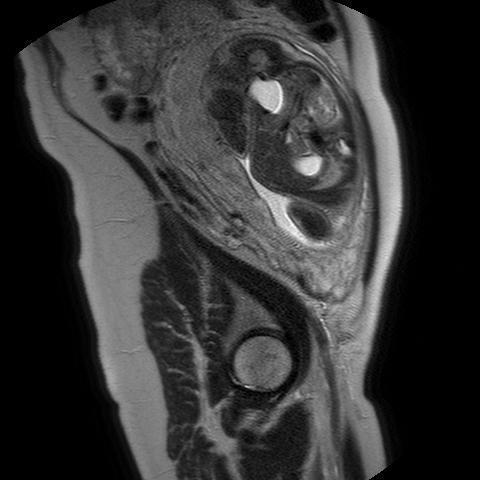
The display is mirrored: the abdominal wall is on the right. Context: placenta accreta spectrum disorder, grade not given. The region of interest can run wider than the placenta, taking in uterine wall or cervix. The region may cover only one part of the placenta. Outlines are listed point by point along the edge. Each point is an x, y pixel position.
MRI of the pelvis in pregnancy, sagittal plane, single-shot fast spin echo.
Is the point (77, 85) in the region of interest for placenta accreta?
No.
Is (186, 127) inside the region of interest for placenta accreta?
Yes.
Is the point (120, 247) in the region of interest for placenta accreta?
No, it is outside.
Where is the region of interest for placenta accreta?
Region of interest for placenta accreta: outline 237,21 206,27 185,40 166,60 154,87 155,137 173,165 222,216 247,235 269,240 275,228 270,214 241,168 214,138 197,88 206,59 217,42 268,31 261,22.